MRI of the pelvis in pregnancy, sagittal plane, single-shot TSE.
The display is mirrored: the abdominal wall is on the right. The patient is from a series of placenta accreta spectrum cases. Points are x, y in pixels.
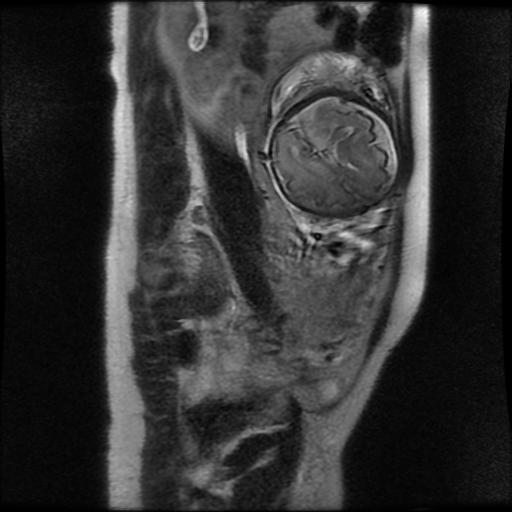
Position of the maternal bowel: (379, 36).
Position of the fetal brain: (380, 188) and (321, 203).
Position of the iliopsoas muscle: (231, 201).
Position of the placenta: (343, 319).
Position of the hip or thigh muscle: (273, 479).
Position of the gluteal muscle: (159, 482).